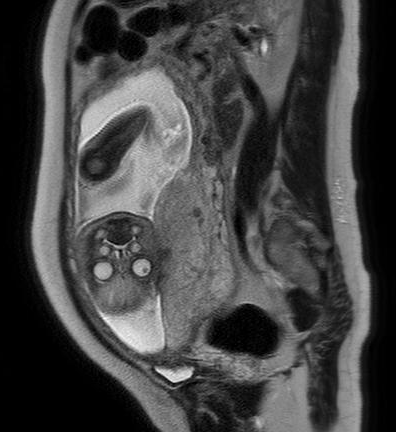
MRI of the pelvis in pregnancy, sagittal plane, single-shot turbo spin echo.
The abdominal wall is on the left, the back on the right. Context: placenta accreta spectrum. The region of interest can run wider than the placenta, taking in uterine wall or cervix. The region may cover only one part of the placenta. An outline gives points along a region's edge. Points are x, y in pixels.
- At its thickest the placenta accreta region of interest measures about 35% of its long extent.
Placenta accreta region of interest: outline 217,166 233,279 219,308 186,346 169,351 162,285 170,250 157,200 171,180 192,169.